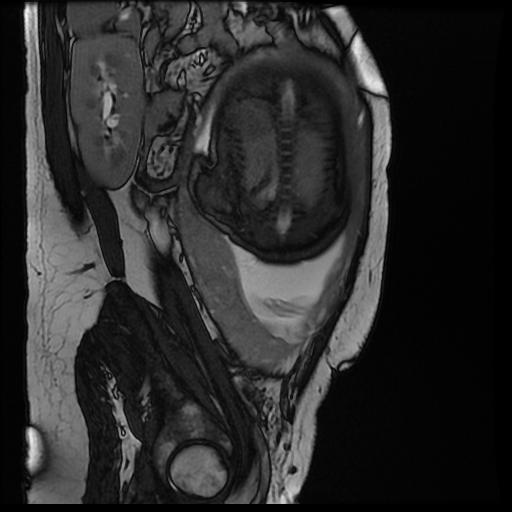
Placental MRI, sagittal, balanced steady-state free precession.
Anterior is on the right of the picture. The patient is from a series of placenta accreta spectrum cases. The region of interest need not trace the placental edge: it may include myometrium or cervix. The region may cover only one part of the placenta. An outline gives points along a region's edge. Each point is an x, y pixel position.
The placenta accreta region of interest spans about 35% of the picture's height.
{"placenta accreta region of interest": "outline (178, 190) (186, 256) (198, 293) (219, 332) (241, 360) (280, 372) (297, 361) (301, 347) (263, 331) (246, 312) (243, 286) (226, 244)"}